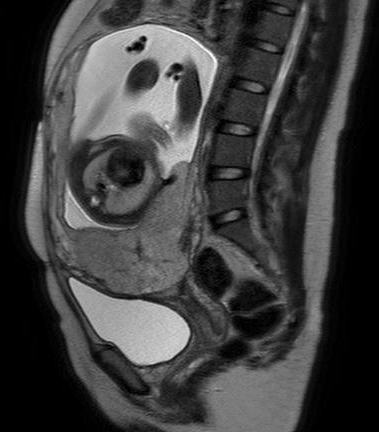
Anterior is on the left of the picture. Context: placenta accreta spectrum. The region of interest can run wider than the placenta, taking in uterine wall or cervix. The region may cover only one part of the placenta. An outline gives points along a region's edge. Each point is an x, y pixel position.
Placental MRI, sagittal, single-shot turbo spin echo (ssh-TSE).
Placental region of interest: outline 72,80 75,96 63,175 68,224 135,228 166,174 184,161 199,161 200,226 191,281 218,305 220,337 196,338 193,328 166,305 118,297 79,281 59,256 51,216 50,123 56,86.
- From top to bottom the region covers roughly 60% of the picture.